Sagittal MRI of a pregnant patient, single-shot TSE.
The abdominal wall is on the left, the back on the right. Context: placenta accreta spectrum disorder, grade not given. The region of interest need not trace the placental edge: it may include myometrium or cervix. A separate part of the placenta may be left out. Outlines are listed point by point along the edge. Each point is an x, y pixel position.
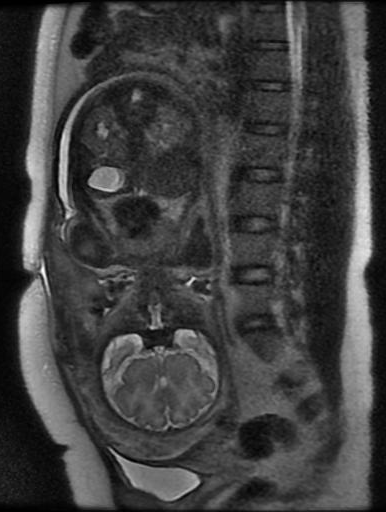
Region of interest for placenta accreta: outline 49,219 59,244 99,275 93,328 102,397 125,424 158,432 201,428 235,398 228,423 193,455 162,464 132,460 104,440 86,411 55,328 42,238.
The region takes up about 5% of the picture's area. It spans about 50% of the picture's height.